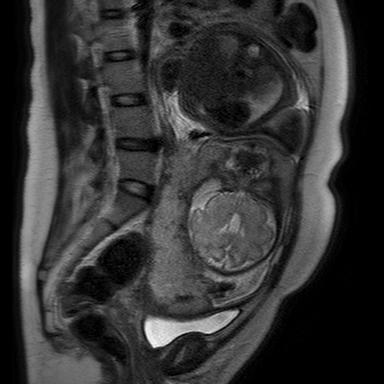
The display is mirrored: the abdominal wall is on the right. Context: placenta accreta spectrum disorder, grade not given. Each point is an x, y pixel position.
MRI of the pelvis in pregnancy, sagittal plane, single-shot turbo spin echo (ssh-TSE).
Fetal trunk: (207, 78).
Fetal limb: (288, 136).
Maternal vertebral body: (139, 165).
Fetal brain: (207, 224).
Subcutaneous fat: (309, 236).
Rectum or sigmoid colon: (119, 264).
Placenta: (178, 265).